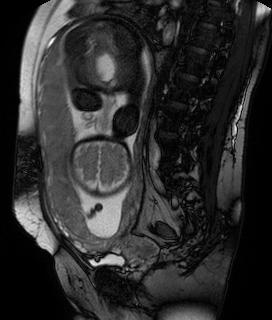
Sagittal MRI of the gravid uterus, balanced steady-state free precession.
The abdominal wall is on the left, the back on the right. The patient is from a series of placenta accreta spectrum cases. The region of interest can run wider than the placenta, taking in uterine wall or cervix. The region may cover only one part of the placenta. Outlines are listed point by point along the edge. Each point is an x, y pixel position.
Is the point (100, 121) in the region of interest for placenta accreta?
No, it lies outside the region.
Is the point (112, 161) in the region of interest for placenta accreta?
No, it is outside.
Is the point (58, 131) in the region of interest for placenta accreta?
Yes, it is inside.
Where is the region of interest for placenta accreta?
Region of interest for placenta accreta: outline 58,31 61,31 57,49 63,99 71,121 66,177 86,228 94,236 105,240 112,237 120,226 123,204 132,187 139,160 143,192 130,232 148,236 155,241 157,256 148,265 136,266 122,255 110,252 86,254 60,232 49,211 37,122 37,82 45,49 51,37.